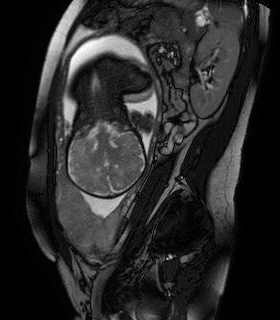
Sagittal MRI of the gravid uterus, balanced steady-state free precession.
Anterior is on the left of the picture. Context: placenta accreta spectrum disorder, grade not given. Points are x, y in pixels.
Position of the amniotic fluid: (108, 43).
Position of the fetal trunk: (126, 72).
Position of the maternal kidney: (203, 104).
Position of the fetal brain: (79, 161).
Position of the placenta: (61, 179) and (88, 224).
Position of the iliopsoas muscle: (131, 249).
Position of the hip or thigh muscle: (115, 294).